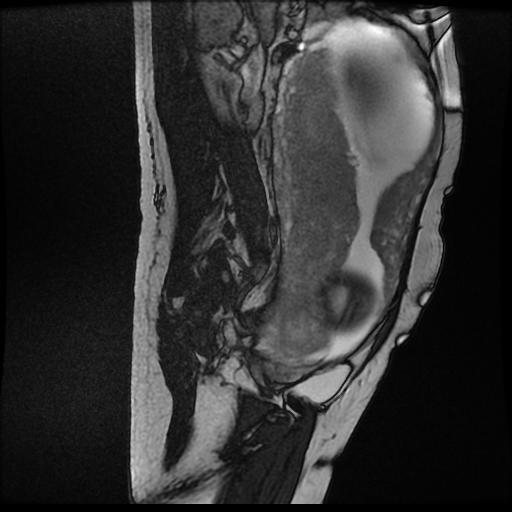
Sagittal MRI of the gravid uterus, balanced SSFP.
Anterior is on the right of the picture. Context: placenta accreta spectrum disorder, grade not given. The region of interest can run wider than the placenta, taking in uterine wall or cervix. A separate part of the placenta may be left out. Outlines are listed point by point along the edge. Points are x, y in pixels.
Position of the region of interest for placenta accreta: outline 317,43 291,56 278,81 271,159 282,247 257,341 244,354 262,386 268,384 265,375 288,383 319,364 328,338 316,304 319,283 343,261 358,224 348,147 329,109 335,84.
Measurements: The region spans about 65% of the picture's height. It is at most about 25% as thick as it is long.